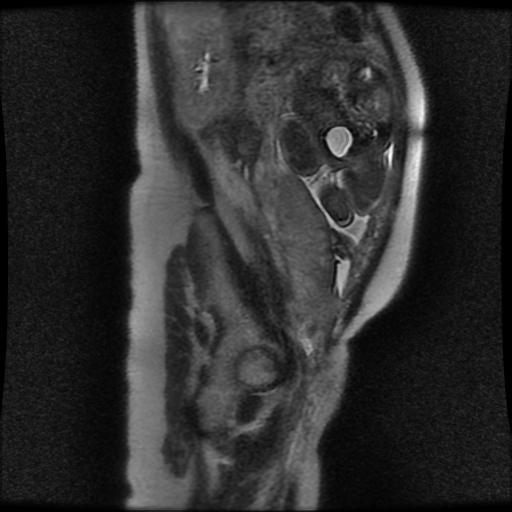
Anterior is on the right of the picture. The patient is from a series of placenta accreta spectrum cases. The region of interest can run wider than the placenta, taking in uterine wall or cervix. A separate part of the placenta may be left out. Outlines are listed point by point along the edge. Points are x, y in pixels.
MRI of the pelvis in pregnancy, sagittal plane, single-shot turbo spin echo (ssh-TSE).
{"placental region of interest": "outline 263,161 254,161 252,189 287,314 299,341 313,352 342,322 350,302 334,296 322,213 294,176"}
At its thickest the region measures about 30% of its long extent. It fills about 4% of the picture.